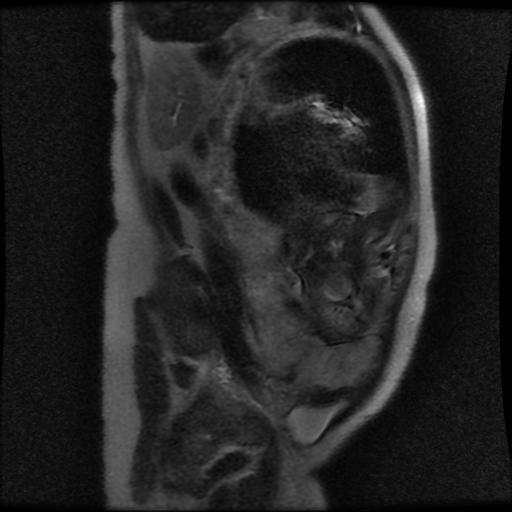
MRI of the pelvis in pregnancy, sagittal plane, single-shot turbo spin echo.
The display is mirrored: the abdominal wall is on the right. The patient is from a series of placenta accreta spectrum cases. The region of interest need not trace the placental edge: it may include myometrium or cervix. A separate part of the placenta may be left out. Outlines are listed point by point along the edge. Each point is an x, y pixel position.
Placental region of interest: outline 214,194 241,262 252,355 272,385 293,397 361,382 380,340 320,340 279,257 276,235.
The region spans about 40% of the picture's height.